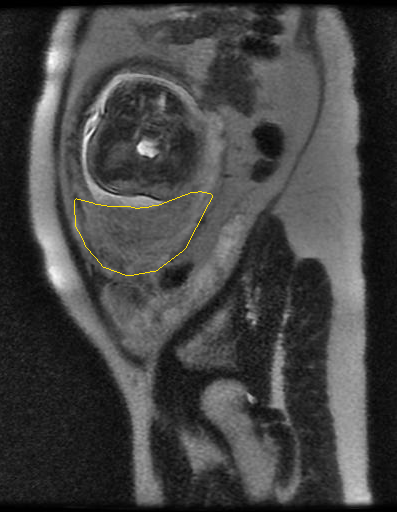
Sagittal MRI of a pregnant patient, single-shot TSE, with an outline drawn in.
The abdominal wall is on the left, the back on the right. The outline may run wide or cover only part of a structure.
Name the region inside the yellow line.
The placental region of interest. From top to bottom the region covers roughly 15% of the picture.